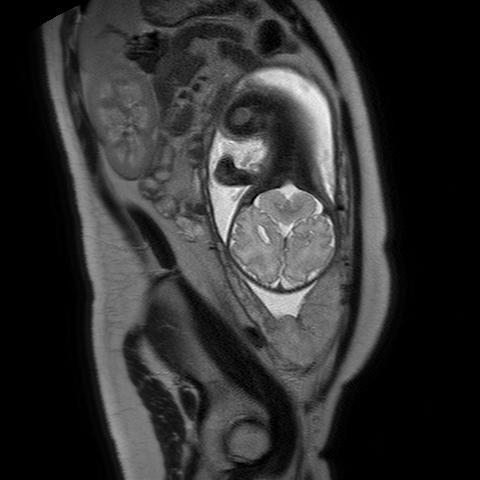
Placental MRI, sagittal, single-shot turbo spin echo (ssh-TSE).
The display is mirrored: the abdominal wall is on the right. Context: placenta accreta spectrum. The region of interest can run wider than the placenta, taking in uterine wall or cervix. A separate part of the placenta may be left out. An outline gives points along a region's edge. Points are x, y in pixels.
Placenta accreta region of interest: outline 345,249 339,249 332,267 306,298 296,319 285,316 279,320 262,314 267,340 288,368 301,368 311,362 342,321 349,274.
- The region spans about 25% of the picture's height.
- It takes up about 2% of the picture's area.